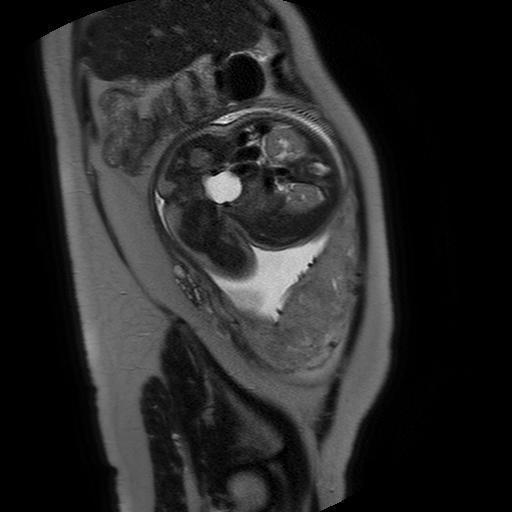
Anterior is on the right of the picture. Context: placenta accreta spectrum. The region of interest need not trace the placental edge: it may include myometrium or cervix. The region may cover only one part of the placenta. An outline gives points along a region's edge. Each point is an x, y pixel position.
Sagittal MRI of a pregnant patient, two sequences at about the same level.
Image 1, single-shot turbo spin echo (ssh-TSE): placental region of interest, outline 352,190 336,228 295,286 276,324 245,313 219,294 248,360 272,371 304,369 319,365 339,340 356,298 360,260 358,210.
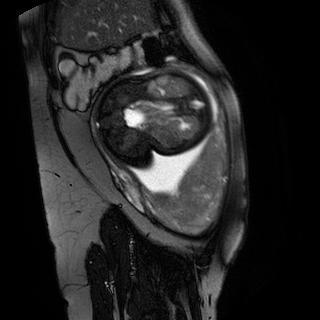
Image 2, balanced turbo field echo: region of interest, outline 218,135 211,136 198,163 185,173 176,198 146,189 144,200 151,218 178,233 202,237 216,219 227,187 229,153 225,139.